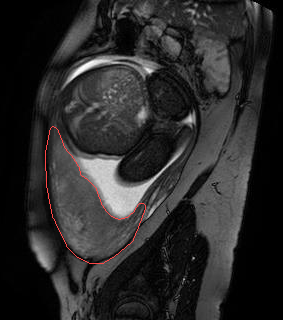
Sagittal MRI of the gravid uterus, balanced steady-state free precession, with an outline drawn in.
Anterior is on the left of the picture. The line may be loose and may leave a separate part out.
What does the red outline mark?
The placental region of interest. It fills about 6% of the picture. It spans about 40% of the picture's height.